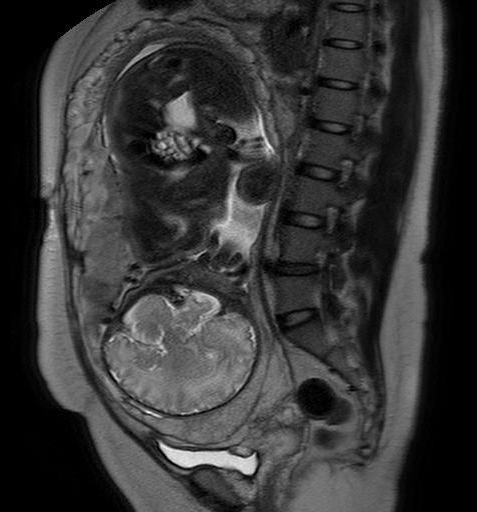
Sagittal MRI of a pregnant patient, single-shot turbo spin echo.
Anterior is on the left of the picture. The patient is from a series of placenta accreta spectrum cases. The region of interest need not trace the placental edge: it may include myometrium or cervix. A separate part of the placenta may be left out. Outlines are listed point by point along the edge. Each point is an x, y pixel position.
Position of the placenta accreta region of interest: outline (108, 157) (113, 179) (115, 227) (125, 258) (98, 312) (98, 346) (116, 384) (133, 404) (163, 420) (197, 419) (232, 404) (248, 386) (259, 361) (262, 331) (252, 300) (252, 260) (260, 245) (264, 301) (289, 373) (280, 396) (292, 401) (300, 416) (299, 422) (254, 440) (222, 447) (171, 445) (122, 404) (104, 384) (83, 348) (71, 293) (71, 275) (81, 244) (103, 201).
The region fills about 5% of the picture. It spans about 55% of the picture's height.